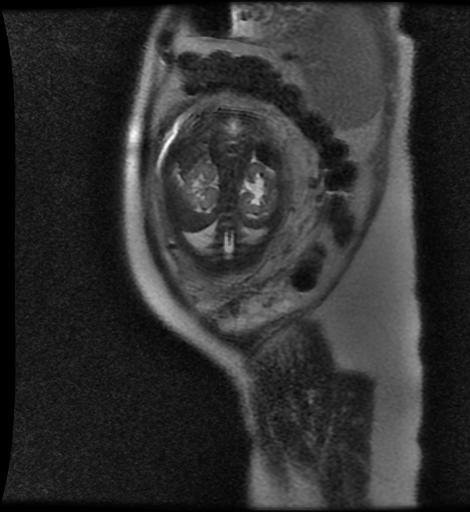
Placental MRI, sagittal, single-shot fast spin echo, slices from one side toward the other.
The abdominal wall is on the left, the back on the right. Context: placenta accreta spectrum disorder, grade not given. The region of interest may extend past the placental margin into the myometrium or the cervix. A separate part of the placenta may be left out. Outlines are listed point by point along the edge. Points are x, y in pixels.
Image 1: region of interest for placenta accreta, outline 268,108 283,116 317,153 320,206 311,241 274,292 275,300 237,321 219,321 192,302 162,246 170,240 185,267 210,280 237,278 263,264 294,216 292,167.
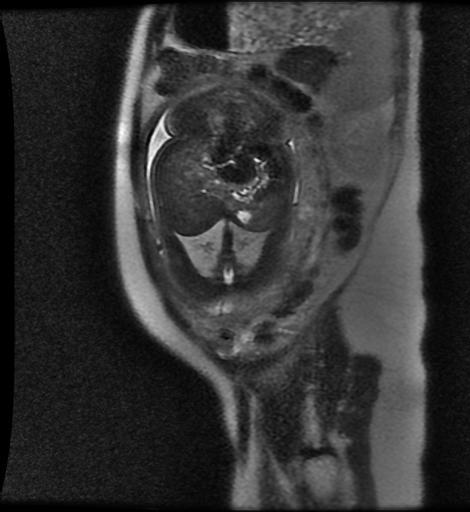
Image 2: region of interest, outline 292,114 312,127 321,158 327,193 321,254 300,284 257,326 242,349 228,354 184,322 175,300 205,315 221,315 265,296 282,278 291,252 301,196.
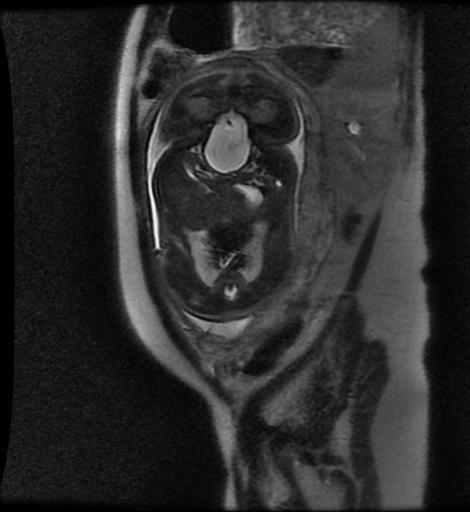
Image 3: region of interest, outline 299,94 314,100 322,120 323,150 331,191 334,230 332,242 319,271 286,323 253,349 240,364 212,358 195,337 203,335 208,339 231,340 244,333 253,320 274,306 285,293 296,272 304,247 301,187 306,162 306,123.
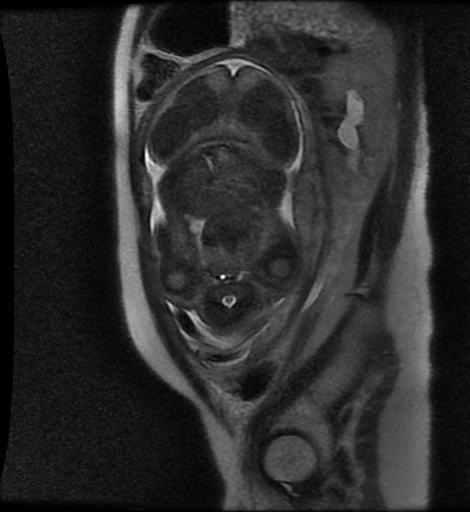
Image 4: region of interest, outline 300,95 315,124 326,207 322,245 307,291 291,322 273,345 255,358 251,351 257,337 268,327 278,308 293,290 303,267 304,237 297,224 294,204 298,175 307,146.
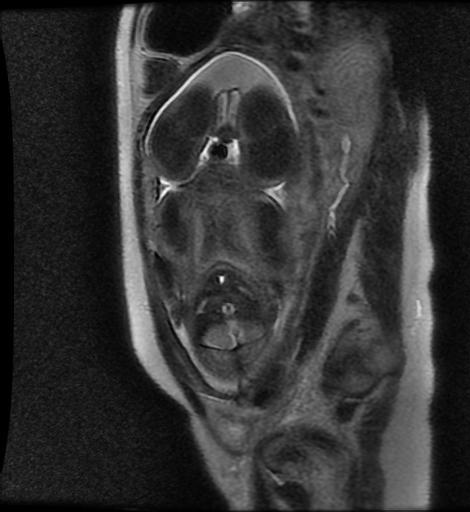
Image 5: region of interest, outline 306,133 313,171 315,209 309,259 286,338 285,314 292,254 290,194.
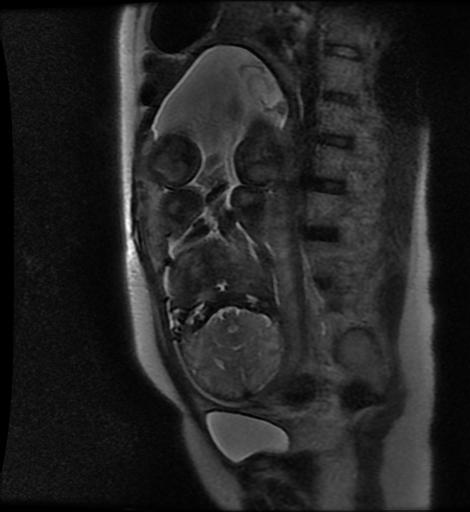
Image 6: region of interest, outline 294,118 293,222 304,300 304,357 300,370 293,377 264,394 282,371 289,342 278,266 266,242 265,222 270,197 287,173 282,139 287,125.
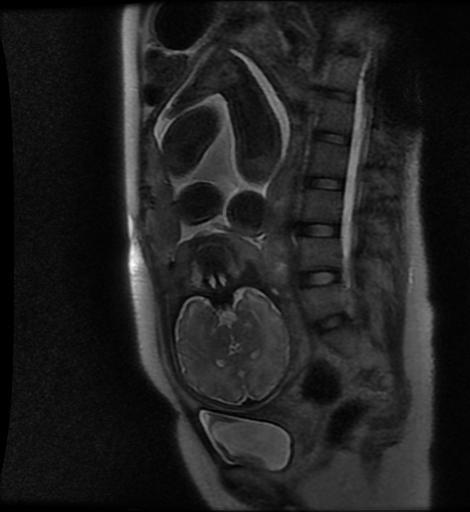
Image 7: region of interest, outline 296,119 302,125 304,152 290,211 290,251 309,358 295,377 287,398 309,403 321,416 319,433 310,446 295,428 261,415 292,376 296,355 295,333 282,291 272,284 264,256 266,232 275,218 269,200 269,183 288,157 292,125.
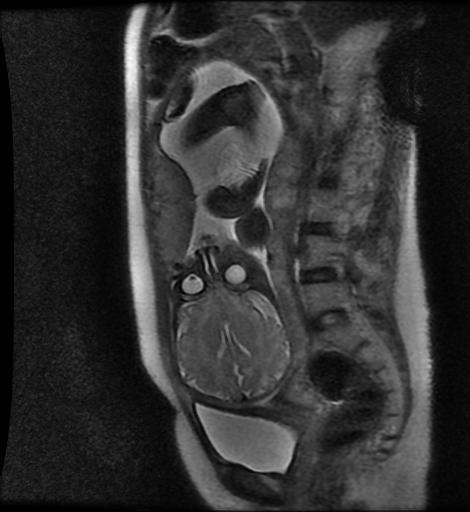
Image 8: region of interest, outline 288,136 302,143 303,153 291,271 305,337 306,378 310,389 320,400 322,414 318,420 308,425 290,424 263,413 266,405 291,381 293,367 293,336 270,275 274,218 267,207 266,199 266,185 272,164.
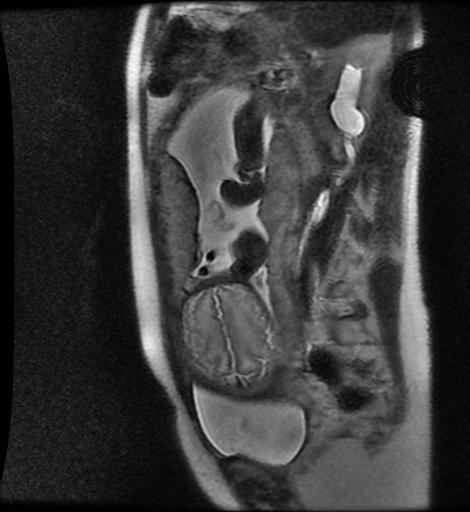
Image 9: region of interest, outline 283,120 299,171 299,248 292,278 296,324 306,373 331,393 333,408 273,394 283,377 284,356 271,299 271,235 263,218 262,193 271,147.